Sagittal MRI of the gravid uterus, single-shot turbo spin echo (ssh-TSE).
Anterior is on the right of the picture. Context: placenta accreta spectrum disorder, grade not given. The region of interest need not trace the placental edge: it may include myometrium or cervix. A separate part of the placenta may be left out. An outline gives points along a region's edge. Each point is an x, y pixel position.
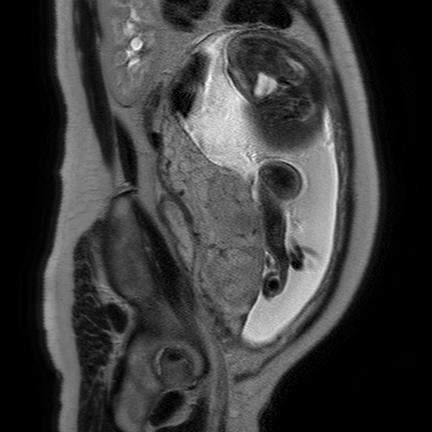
The placental region of interest spans about 40% of the picture's height.
Position of the placental region of interest: outline 218,167 197,167 170,179 188,207 197,238 195,273 203,303 218,327 238,343 258,292 262,252 250,190 239,174.